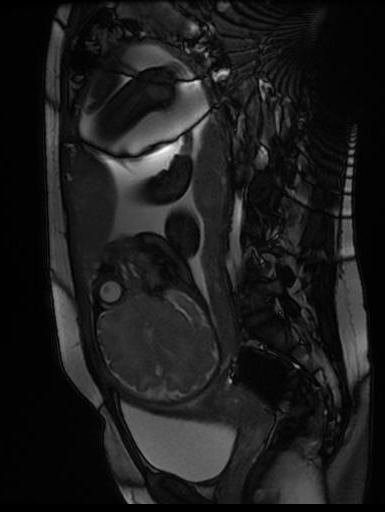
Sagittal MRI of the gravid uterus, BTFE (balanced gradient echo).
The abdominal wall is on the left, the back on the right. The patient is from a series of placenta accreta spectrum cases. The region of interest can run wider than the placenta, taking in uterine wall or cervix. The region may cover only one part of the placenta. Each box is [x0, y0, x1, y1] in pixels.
Position of the placental region of interest: box [62, 150, 114, 279].
Measurements: The region spans about 25% of the picture's height.